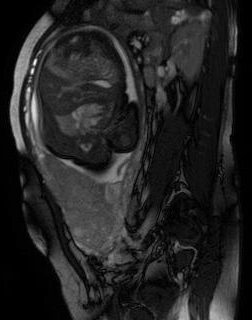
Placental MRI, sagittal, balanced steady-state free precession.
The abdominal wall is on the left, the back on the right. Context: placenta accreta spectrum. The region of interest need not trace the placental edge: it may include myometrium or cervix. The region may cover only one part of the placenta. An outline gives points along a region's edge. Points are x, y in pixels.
The placental region of interest is at most about 50% as thick as it is long. It fills about 6% of the picture.
{"placental region of interest": "outline 43,154 98,184 113,186 121,182 128,190 127,210 116,242 103,253 85,253 74,241 62,209 32,159"}